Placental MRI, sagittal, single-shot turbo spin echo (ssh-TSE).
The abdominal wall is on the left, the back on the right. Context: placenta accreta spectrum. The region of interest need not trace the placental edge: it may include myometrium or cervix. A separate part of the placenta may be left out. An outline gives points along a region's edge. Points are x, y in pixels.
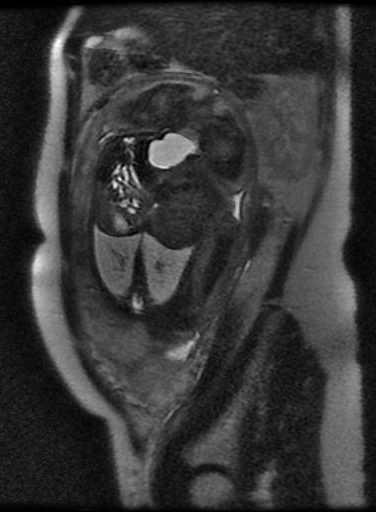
Position of the placental region of interest: outline 99,116 85,218 88,282 99,317 118,340 150,362 186,362 196,351 206,350 192,390 174,407 156,413 130,401 104,373 88,345 78,298 71,248 71,194 84,139.
From top to bottom the region covers roughly 60% of the picture. At its thickest the region measures about 15% of its long extent.